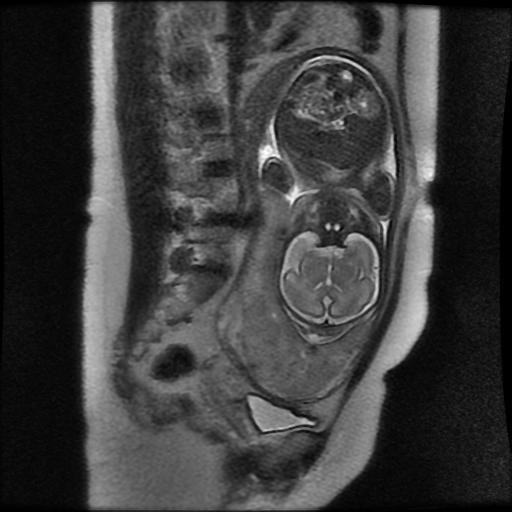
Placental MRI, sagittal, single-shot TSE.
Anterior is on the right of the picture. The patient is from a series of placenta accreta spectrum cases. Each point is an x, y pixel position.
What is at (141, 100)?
Paraspinal muscle.
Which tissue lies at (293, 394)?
Myometrium.
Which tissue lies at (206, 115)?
Maternal vertebral body.
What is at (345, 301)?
Fetal brain.
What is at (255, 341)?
Placenta.